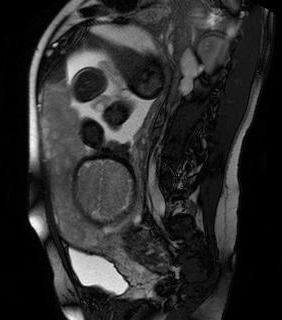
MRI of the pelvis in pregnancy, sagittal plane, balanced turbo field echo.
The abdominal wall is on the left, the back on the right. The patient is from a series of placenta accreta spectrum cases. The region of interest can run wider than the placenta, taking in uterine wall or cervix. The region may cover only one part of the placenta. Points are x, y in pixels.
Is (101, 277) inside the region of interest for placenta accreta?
No, it is outside.
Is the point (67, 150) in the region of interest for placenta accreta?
Yes, it lies within the region.
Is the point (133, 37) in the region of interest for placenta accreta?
No.